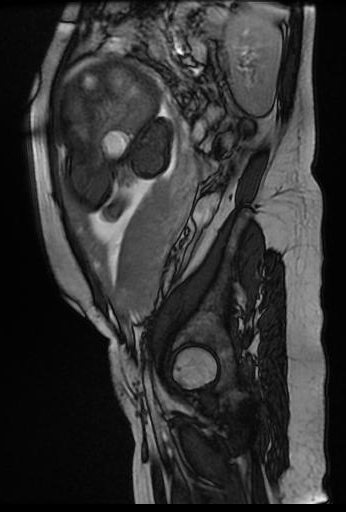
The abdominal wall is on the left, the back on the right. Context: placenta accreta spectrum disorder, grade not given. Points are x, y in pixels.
Sagittal MRI of the gravid uterus, balanced turbo field echo.
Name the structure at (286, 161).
Subcutaneous fat.
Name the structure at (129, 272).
Placenta.
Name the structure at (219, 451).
Hip or thigh muscle.
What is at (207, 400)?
Hip bone.
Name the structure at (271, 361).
Gluteal muscle.